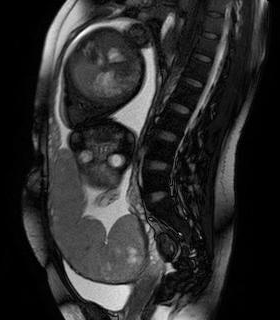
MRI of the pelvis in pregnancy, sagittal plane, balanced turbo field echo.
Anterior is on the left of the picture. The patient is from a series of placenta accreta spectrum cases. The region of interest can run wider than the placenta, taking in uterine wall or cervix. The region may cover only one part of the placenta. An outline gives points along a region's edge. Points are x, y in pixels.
Position of the placental region of interest: outline 57,148 66,149 72,156 84,190 84,208 77,219 98,220 105,244 118,218 133,214 129,192 139,195 164,265 161,273 120,283 91,279 73,270 55,243 48,221 47,167 49,155.
The region fills about 9% of the picture. It spans about 40% of the picture's height.